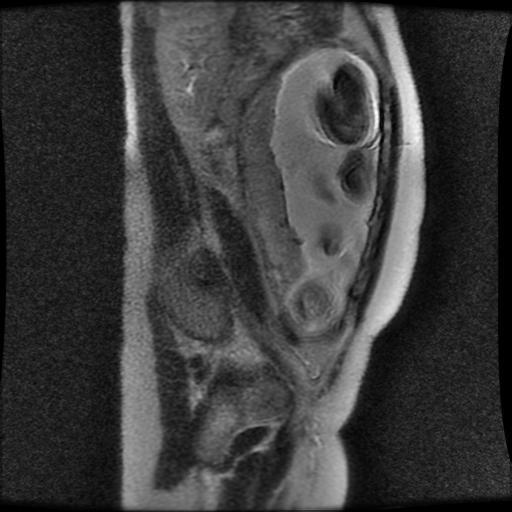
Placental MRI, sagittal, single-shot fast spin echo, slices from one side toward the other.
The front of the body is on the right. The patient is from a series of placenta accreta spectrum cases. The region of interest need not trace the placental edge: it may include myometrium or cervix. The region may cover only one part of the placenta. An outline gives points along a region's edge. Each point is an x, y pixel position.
Image 1: placental region of interest, outline 275,77 245,112 241,156 250,216 278,314 283,293 303,274 304,261 290,235 281,180 268,145.
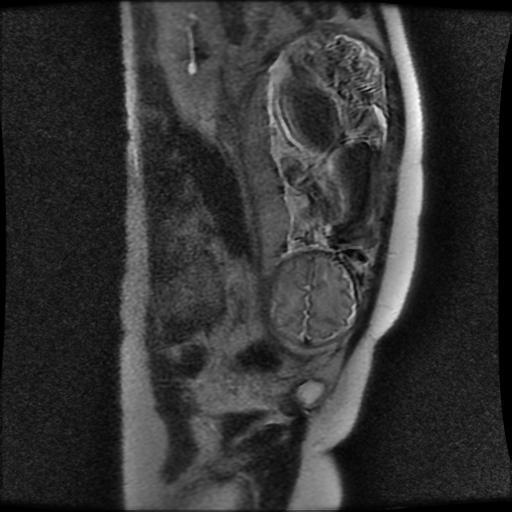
Image 2: region of interest, outline 264,69 253,76 238,122 258,241 261,286 280,258 290,216 269,152 264,113.
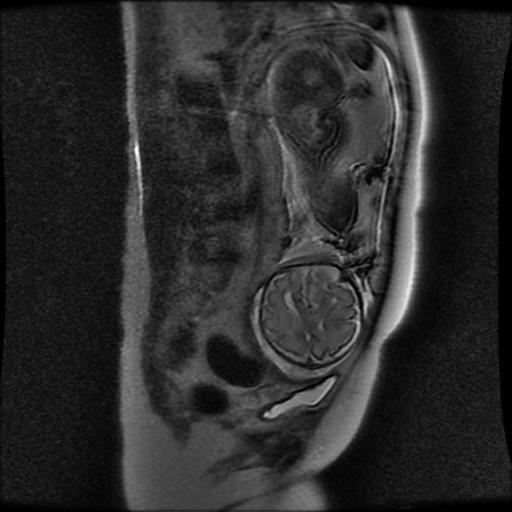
Image 3: region of interest, outline 256,117 249,125 257,157 260,192 258,246 244,308 277,261 283,228 280,145 268,125.
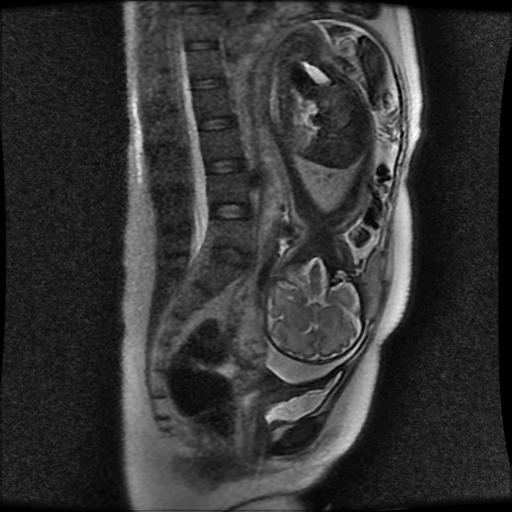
Image 4: region of interest, outline 259,76 250,84 250,110 263,181 257,246 252,266 234,297 230,327 232,352 240,362 252,367 239,375 235,384 237,400 248,406 278,397 289,386 264,366 258,308 263,267 276,239 282,212 276,153 264,124.
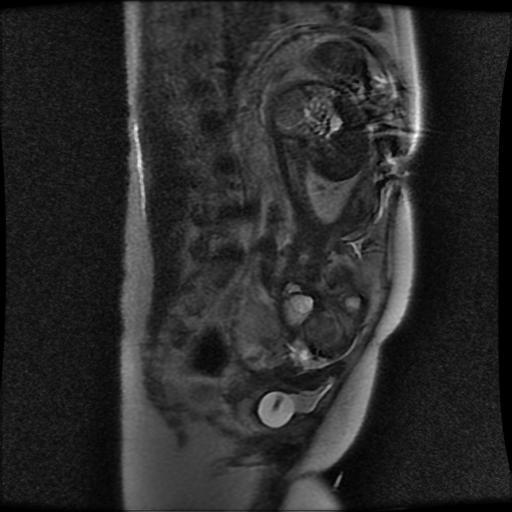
Image 5: region of interest, outline 255,69 243,89 239,142 258,194 259,221 232,318 233,363 225,401 239,400 293,368 261,273 263,228 272,203 273,188 271,162 257,103.
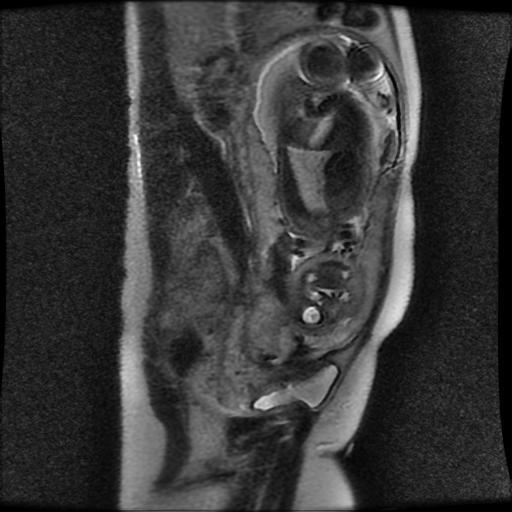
Image 6: region of interest, outline 245,113 227,133 250,204 251,247 227,334 226,390 260,387 276,374 294,340 270,278 271,252 282,232 273,163 257,123.
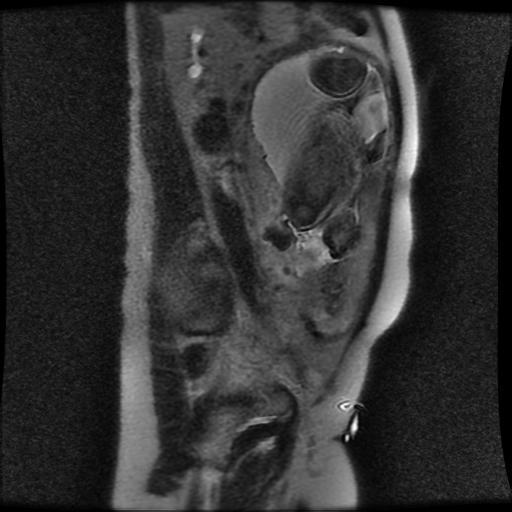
Image 7: region of interest, outline 237,124 231,142 238,193 257,282 271,323 285,346 324,345 348,329 363,301 376,261 387,173 380,169 362,189 363,240 357,253 349,257 351,286 341,310 324,321 311,320 299,304 294,280 296,244 279,218 279,186 265,164 259,143.
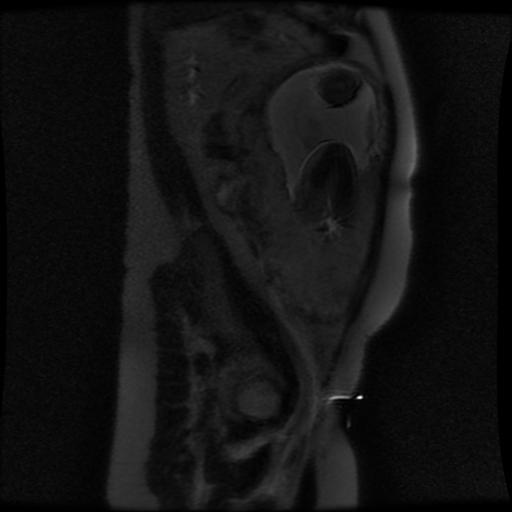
Image 8: region of interest, outline 249,110 243,112 241,121 243,192 259,259 279,295 301,319 333,323 346,312 364,274 377,216 379,155 366,168 362,201 354,218 333,238 321,239 303,228 288,206 282,171 264,143 258,115.
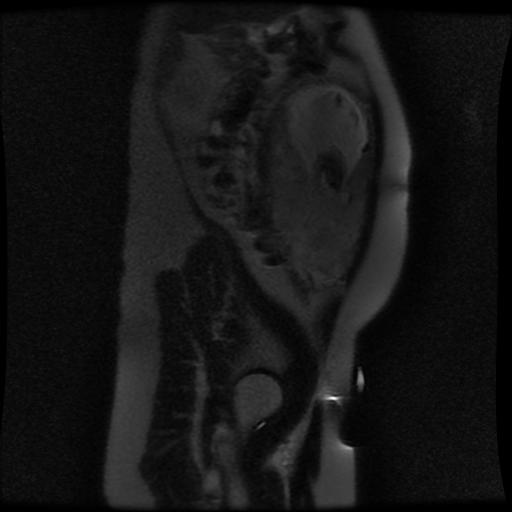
Image 9: region of interest, outline 280,114 272,119 261,164 266,218 288,277 303,290 322,290 343,283 352,268 373,171 369,145 353,171 347,200 333,208 306,190.